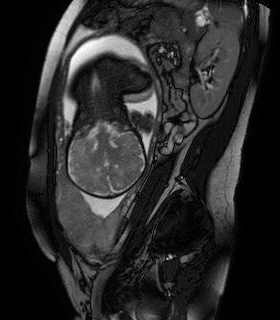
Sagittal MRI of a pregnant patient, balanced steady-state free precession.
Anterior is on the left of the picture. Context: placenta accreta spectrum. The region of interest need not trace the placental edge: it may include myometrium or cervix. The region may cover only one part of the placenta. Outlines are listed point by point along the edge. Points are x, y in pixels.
- From top to bottom the region of interest for placenta accreta covers roughly 30% of the picture.
- It is at most about 40% as thick as it is long.
Region of interest for placenta accreta: outline (60, 160) (66, 180) (96, 216) (107, 218) (120, 202) (130, 202) (119, 223) (113, 246) (102, 259) (91, 260) (79, 251) (62, 228) (54, 200) (54, 182).